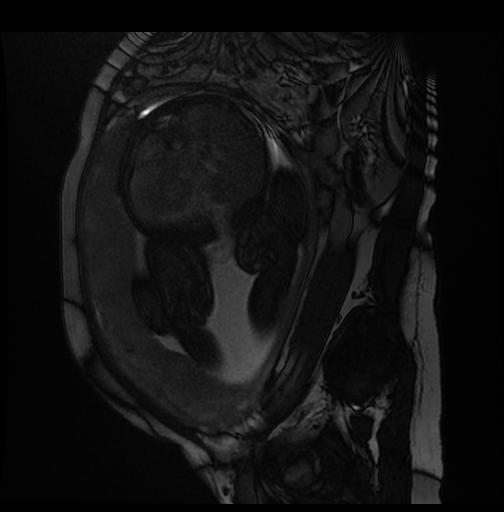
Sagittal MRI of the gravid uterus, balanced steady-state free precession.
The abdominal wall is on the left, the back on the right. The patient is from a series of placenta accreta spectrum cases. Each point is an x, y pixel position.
Position of the fetal limb: (248, 234).
Position of the paraspinal muscle: (391, 266).
Position of the iliopsoas muscle: (335, 270).
Position of the placenta: (113, 316).
Position of the amniotic fluid: (244, 354).